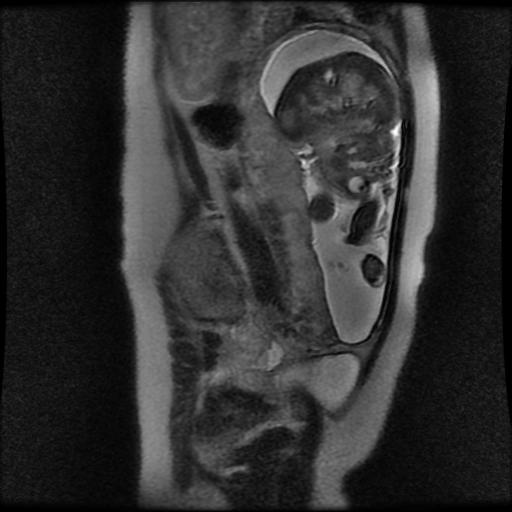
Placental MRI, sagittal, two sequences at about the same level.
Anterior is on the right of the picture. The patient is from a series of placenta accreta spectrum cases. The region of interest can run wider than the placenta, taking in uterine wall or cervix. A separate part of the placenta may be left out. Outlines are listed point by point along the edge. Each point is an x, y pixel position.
Image 1, single-shot TSE: region of interest for placenta accreta, outline 250,85 244,163 274,251 282,326 310,349 328,345 338,340 308,235 297,160 276,138.
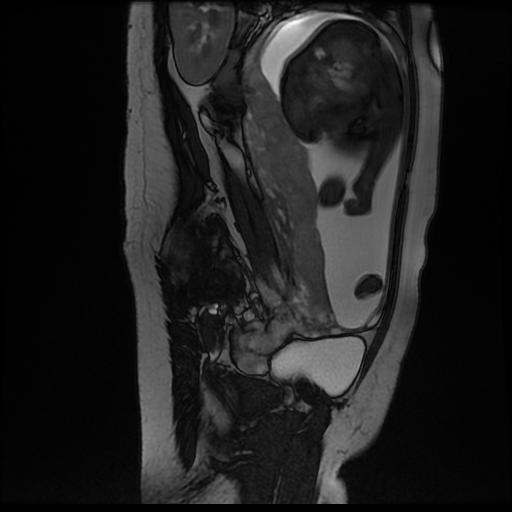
Image 2, balanced steady-state free precession: region of interest, outline 260,70 245,89 245,150 260,182 291,320 306,337 338,335 344,332 327,304 304,151.